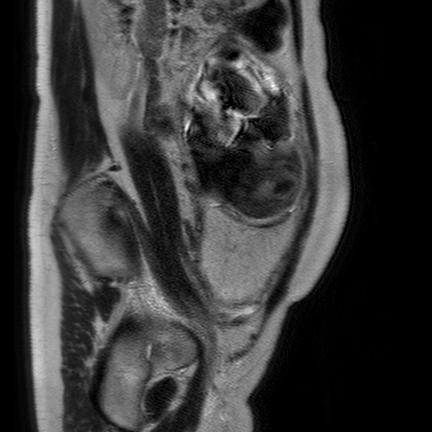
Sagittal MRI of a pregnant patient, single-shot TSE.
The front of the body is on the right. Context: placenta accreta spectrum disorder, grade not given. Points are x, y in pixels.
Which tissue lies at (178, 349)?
Femoral head.
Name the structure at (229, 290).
Placenta.
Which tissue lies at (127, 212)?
Hip bone.
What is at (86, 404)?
Gluteal muscle.
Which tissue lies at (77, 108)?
Paraspinal muscle.